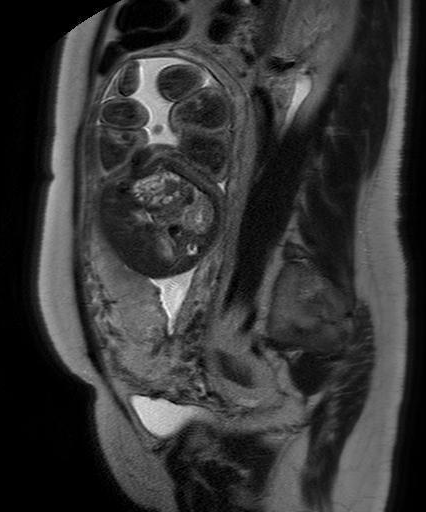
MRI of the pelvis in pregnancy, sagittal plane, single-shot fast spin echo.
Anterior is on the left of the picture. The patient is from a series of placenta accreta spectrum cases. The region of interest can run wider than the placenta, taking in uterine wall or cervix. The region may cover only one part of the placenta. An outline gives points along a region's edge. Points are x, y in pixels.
{"placental region of interest": "outline (87, 203) (93, 240) (154, 287) (172, 330) (194, 272) (224, 245) (202, 333) (205, 373) (220, 396) (178, 401) (139, 393) (116, 368) (82, 272) (79, 240)"}
The region spans about 40% of the picture's height. It takes up about 6% of the picture's area.